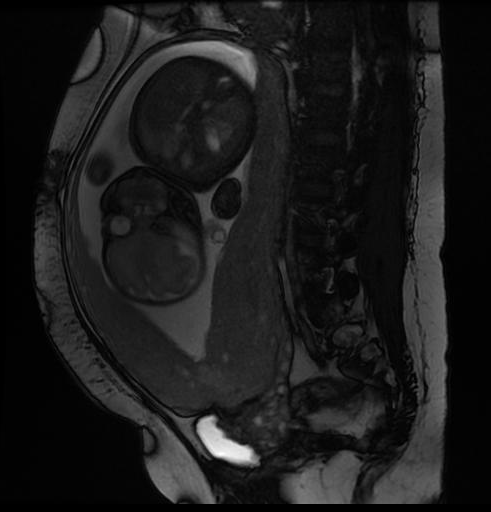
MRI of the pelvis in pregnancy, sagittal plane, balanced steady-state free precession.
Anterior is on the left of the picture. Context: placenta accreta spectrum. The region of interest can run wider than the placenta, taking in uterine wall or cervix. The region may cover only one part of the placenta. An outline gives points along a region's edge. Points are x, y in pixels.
The placenta accreta region of interest spans about 80% of the picture's height.
Position of the placenta accreta region of interest: outline (261, 50) (277, 55) (289, 114) (291, 153) (281, 185) (277, 260) (291, 336) (288, 396) (294, 415) (278, 447) (263, 451) (224, 435) (216, 413) (178, 413) (148, 390) (92, 326) (63, 250) (72, 197) (84, 250) (106, 283) (193, 363) (211, 358) (221, 256) (253, 191).